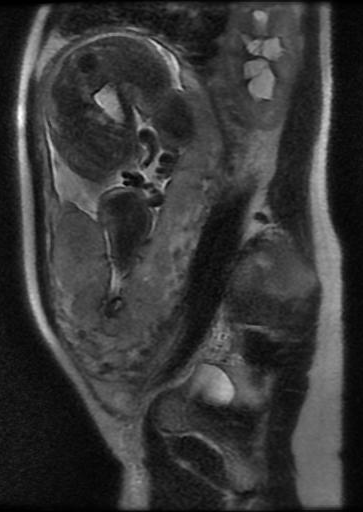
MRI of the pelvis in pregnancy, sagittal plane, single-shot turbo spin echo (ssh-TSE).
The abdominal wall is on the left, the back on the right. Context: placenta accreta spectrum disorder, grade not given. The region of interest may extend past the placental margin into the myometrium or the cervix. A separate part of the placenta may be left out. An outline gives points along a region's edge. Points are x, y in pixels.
From top to bottom the region of interest for placenta accreta covers roughly 60% of the picture.
Position of the region of interest for placenta accreta: outline 188,66 215,105 227,159 197,244 183,328 167,361 144,382 100,378 84,367 61,331 46,269 45,229 62,205 101,226 110,279 102,313 121,316 124,284 198,137 200,113 180,75.